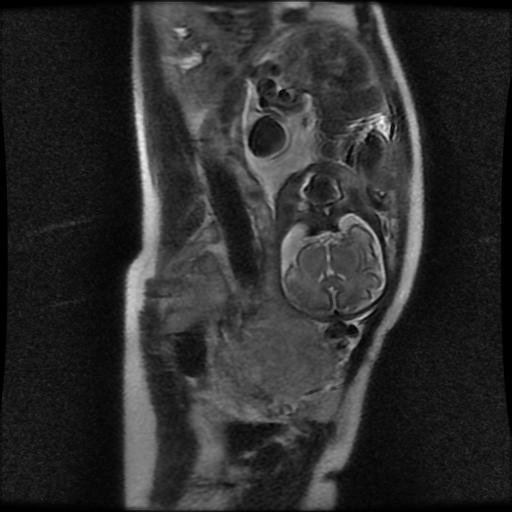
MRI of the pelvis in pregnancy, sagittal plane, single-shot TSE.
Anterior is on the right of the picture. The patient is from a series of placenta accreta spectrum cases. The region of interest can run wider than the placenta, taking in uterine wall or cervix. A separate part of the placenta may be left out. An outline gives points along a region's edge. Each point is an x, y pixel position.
At its thickest the region of interest for placenta accreta measures about 35% of its long extent. It spans about 50% of the picture's height.
Position of the region of interest for placenta accreta: outline 245,164 239,173 262,235 263,265 241,329 218,344 220,377 242,403 260,413 282,413 326,383 335,364 320,332 293,315 280,293 272,223.